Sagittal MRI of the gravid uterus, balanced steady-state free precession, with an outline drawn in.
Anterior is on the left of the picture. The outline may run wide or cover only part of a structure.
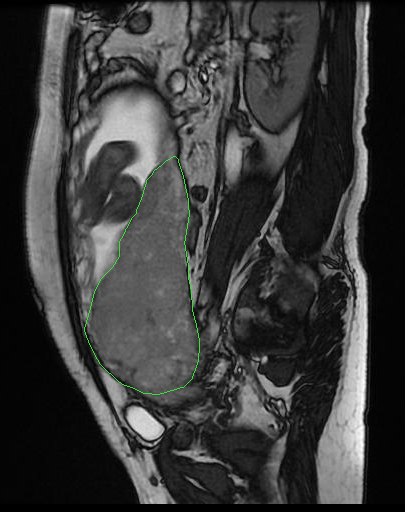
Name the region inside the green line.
The placental region of interest. At its thickest the region measures about 45% of its long extent. From top to bottom the region covers roughly 45% of the picture.